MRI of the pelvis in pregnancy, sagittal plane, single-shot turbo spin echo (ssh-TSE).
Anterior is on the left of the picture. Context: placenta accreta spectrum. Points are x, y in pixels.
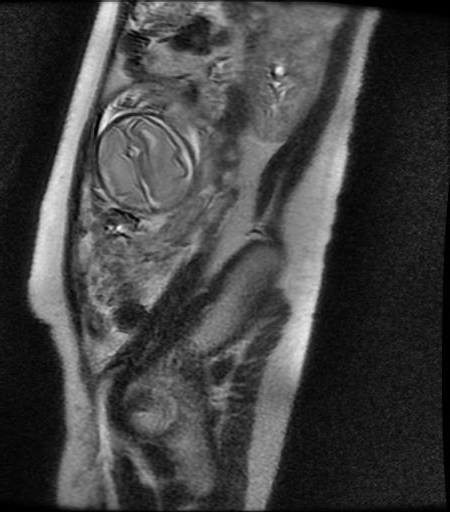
Position of the maternal bowel: (194, 36).
Position of the iliopsoas muscle: (269, 127) and (165, 327).
Position of the fetal brain: (118, 166).
Position of the hip bone: (282, 173).
Position of the placenta: (177, 240) and (87, 244).
Position of the subcutaneous fat: (265, 432).